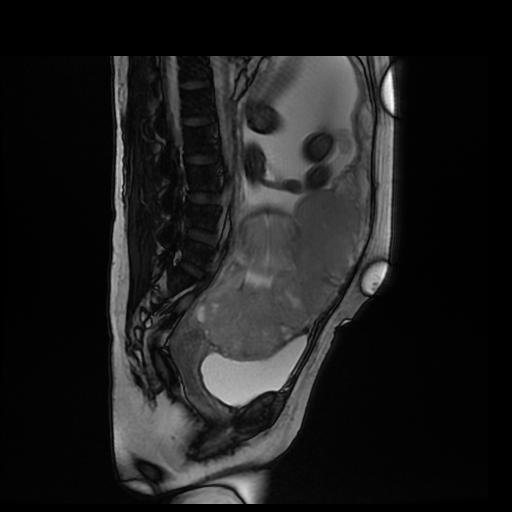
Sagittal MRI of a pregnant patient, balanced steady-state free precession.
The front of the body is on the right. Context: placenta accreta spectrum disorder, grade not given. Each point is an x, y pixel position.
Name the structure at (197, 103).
Maternal vertebral body.
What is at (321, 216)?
Placenta.
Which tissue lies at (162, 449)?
Subcutaneous fat.
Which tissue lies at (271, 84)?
Amniotic fluid.
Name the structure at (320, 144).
Fetal limb.